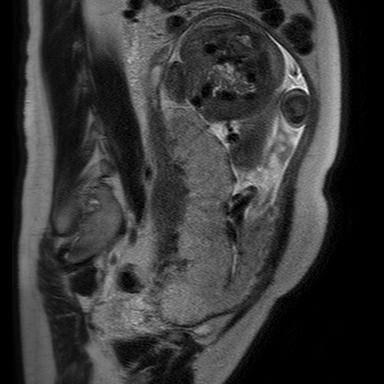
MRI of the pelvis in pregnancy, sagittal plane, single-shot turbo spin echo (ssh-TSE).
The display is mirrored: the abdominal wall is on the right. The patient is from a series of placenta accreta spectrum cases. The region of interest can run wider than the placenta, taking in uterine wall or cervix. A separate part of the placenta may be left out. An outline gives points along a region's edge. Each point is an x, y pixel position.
Region of interest for placenta accreta: outline (183, 108) (148, 114) (157, 160) (151, 194) (160, 241) (149, 296) (168, 323) (194, 326) (245, 299) (262, 271) (275, 232) (277, 205) (270, 205) (250, 224) (229, 281) (232, 252) (225, 205) (233, 186) (227, 153) (201, 118).
- The region takes up about 12% of the picture's area.
- At its thickest the region measures about 35% of its long extent.